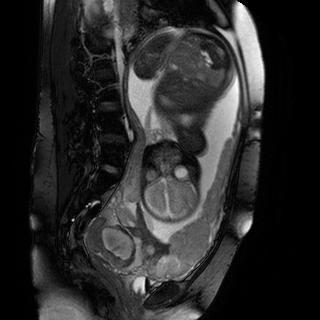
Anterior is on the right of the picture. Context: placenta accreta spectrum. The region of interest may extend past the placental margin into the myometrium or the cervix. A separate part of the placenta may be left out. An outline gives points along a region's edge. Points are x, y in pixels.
Placental MRI, sagittal, balanced SSFP.
- The placenta accreta region of interest spans about 45% of the picture's height.
Placenta accreta region of interest: outline (139, 131) (118, 184) (86, 231) (86, 245) (97, 258) (125, 275) (178, 280) (199, 263) (216, 234) (232, 137) (225, 141) (218, 159) (204, 212) (163, 243) (146, 229) (139, 202) (143, 139).